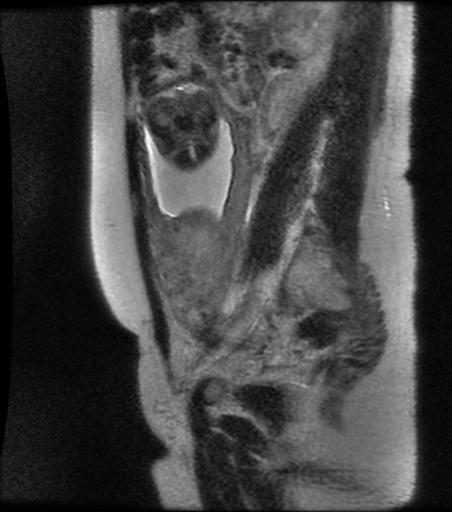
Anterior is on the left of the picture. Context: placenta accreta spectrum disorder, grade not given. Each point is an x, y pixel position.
Placental MRI, sagittal, single-shot turbo spin echo (ssh-TSE).
{"subcutaneous fat": "(106, 82) and (104, 169)", "placenta": "(203, 267)", "hip or thigh muscle": "(216, 475)"}